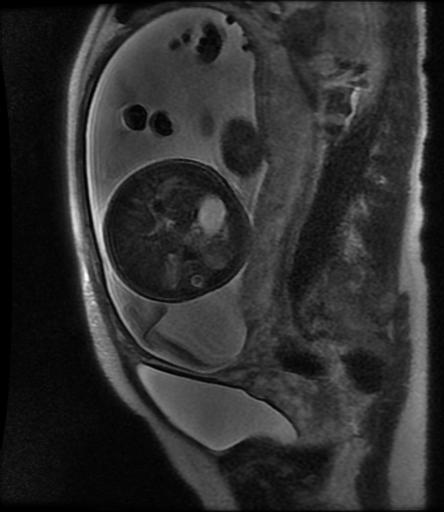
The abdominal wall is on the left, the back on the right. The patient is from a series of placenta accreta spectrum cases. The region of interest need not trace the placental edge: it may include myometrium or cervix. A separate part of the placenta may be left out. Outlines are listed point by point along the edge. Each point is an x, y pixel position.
Sagittal MRI of the gravid uterus, single-shot TSE.
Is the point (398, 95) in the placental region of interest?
No.
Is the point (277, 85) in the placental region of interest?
Yes, it lies within the region.
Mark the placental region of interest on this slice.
Placental region of interest: outline 242,14 256,15 277,30 311,102 314,137 310,170 287,241 279,293 284,328 276,357 285,373 312,379 316,404 308,420 289,417 268,401 215,377 238,361 245,346 243,284 253,257 258,203 271,166 263,148 255,101 258,59.